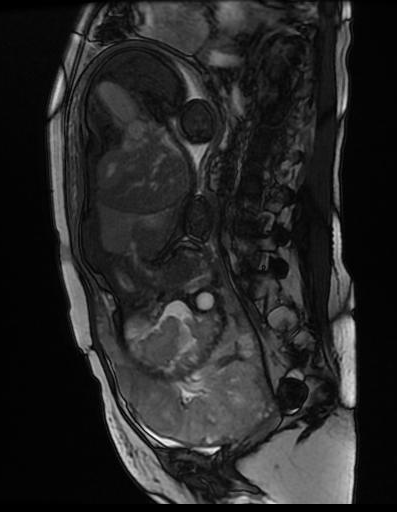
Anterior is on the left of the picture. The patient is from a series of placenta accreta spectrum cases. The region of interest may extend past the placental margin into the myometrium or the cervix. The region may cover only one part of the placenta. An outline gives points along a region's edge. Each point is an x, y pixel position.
MRI of the pelvis in pregnancy, sagittal plane, balanced turbo field echo.
{"placenta accreta region of interest": "outline 229,283 255,328 280,418 254,442 186,448 144,424 119,391 101,341 96,306 99,297 119,347 133,365 159,383 177,388 180,402 186,406 202,392 201,371 223,341 230,313"}
The region fills about 6% of the picture.